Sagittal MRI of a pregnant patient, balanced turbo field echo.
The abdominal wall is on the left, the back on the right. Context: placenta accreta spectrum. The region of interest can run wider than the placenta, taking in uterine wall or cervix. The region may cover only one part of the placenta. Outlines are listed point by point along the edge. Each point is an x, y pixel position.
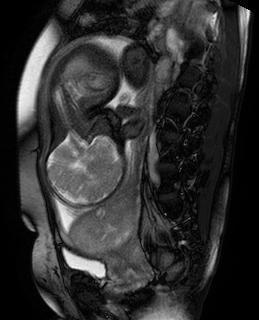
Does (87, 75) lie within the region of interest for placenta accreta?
No, it lies outside the region.
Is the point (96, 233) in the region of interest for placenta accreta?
Yes, it is inside.
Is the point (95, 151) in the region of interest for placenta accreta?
No.
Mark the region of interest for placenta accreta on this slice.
Region of interest for placenta accreta: outline 138,143 143,149 139,236 152,274 140,288 119,291 109,286 106,263 79,252 60,238 87,212 114,199 128,178.